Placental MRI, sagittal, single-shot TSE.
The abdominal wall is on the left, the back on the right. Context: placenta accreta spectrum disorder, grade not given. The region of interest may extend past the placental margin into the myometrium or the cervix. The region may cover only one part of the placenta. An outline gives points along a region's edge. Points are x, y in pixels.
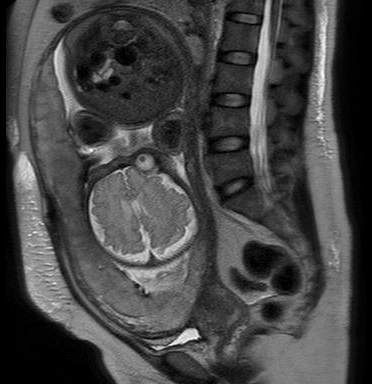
The placenta accreta region of interest spans about 75% of the picture's height.
Position of the placenta accreta region of interest: outline (53, 45) (49, 66) (60, 93) (61, 122) (79, 161) (79, 210) (93, 242) (141, 289) (154, 294) (173, 294) (187, 278) (193, 252) (206, 240) (214, 240) (219, 281) (241, 300) (245, 317) (229, 331) (213, 335) (190, 324) (160, 338) (142, 336) (115, 321) (83, 292) (75, 279) (54, 207) (44, 186) (29, 130) (28, 104) (33, 81) (45, 53).